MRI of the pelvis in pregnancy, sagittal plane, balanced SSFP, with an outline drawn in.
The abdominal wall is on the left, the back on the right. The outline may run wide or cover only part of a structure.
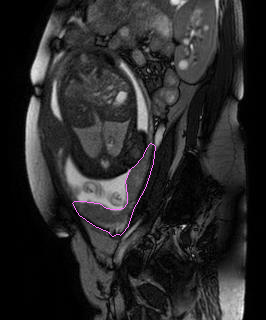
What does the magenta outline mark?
The region of interest for placenta accreta. At its thickest the region measures about 20% of its long extent. From top to bottom the region covers roughly 30% of the picture.